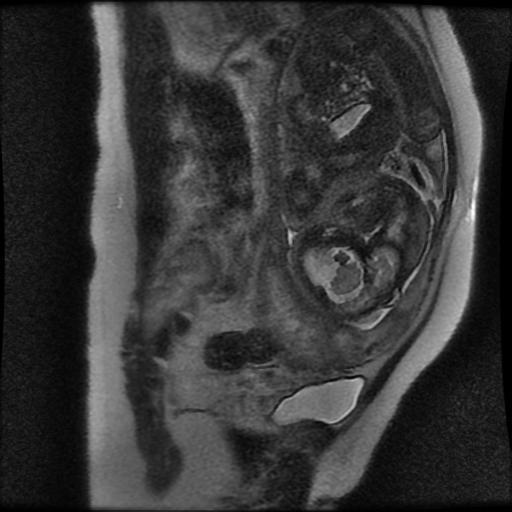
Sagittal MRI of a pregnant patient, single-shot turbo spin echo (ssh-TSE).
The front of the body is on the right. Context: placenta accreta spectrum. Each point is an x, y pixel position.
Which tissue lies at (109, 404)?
Subcutaneous fat.
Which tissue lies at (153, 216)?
Paraspinal muscle.
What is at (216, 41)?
Maternal kidney.
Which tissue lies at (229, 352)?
Rectum or sigmoid colon.
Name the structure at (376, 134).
Fetal trunk.